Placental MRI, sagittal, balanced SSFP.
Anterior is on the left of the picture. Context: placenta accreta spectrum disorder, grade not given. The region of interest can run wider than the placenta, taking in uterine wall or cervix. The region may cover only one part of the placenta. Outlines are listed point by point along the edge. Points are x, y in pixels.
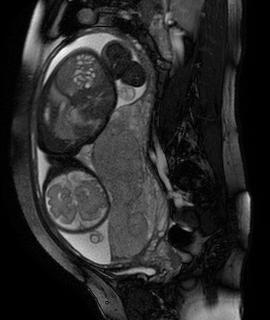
Placenta accreta region of interest: outline 154,95 146,155 166,193 168,225 162,236 181,264 170,269 142,264 113,268 109,264 112,248 108,230 113,195 92,162 95,145 118,110.
Measurements: The region fills about 10% of the picture. At its thickest the region measures about 30% of its long extent.